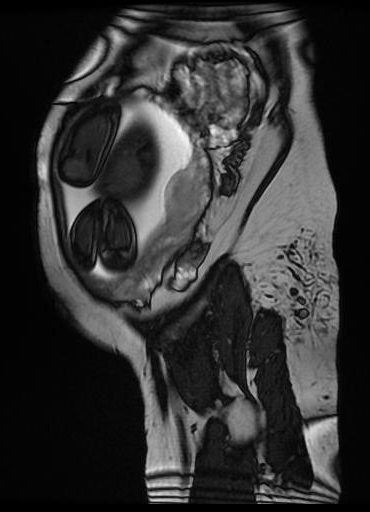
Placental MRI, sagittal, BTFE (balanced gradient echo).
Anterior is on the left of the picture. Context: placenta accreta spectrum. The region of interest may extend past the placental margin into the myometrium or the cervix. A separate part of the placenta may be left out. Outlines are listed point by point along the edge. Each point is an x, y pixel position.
The region of interest for placenta accreta spans about 15% of the picture's height.
Position of the region of interest for placenta accreta: outline 201,153 208,158 211,170 210,195 182,235 166,233 165,188.